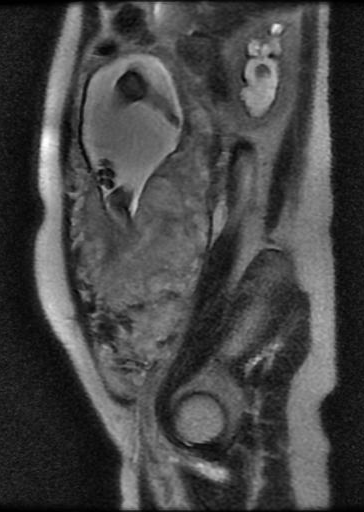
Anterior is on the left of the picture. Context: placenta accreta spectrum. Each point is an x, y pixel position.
Sagittal MRI of the gravid uterus, single-shot fast spin echo.
Amniotic fluid: (126, 135).
Placenta: (189, 187) and (116, 239).
Iliopsoas muscle: (210, 323).
Subcutaneous fat: (311, 381).
Femoral head: (200, 420).